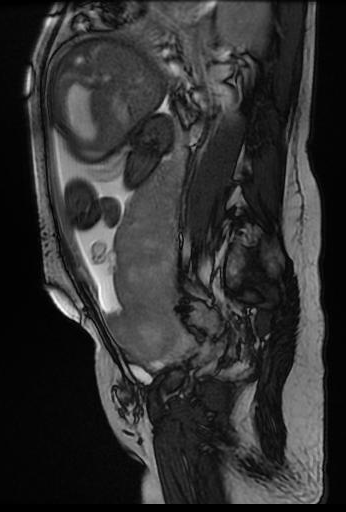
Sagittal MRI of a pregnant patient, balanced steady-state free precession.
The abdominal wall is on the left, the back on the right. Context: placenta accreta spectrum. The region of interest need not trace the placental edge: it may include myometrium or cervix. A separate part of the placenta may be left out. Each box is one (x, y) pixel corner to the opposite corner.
Position of the region of interest for placenta accreta: box (107, 151) to (193, 370).
- The region fills about 7% of the picture.